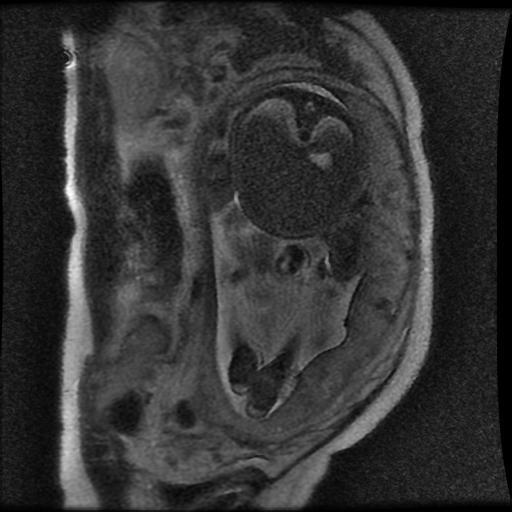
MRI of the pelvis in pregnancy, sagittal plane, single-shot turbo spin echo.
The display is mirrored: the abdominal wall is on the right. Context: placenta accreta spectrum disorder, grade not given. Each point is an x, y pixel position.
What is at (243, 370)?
Fetal limb.
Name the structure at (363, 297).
Placenta.
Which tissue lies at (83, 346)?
Subcutaneous fat.
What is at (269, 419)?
Myometrium.
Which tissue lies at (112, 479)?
Gluteal muscle.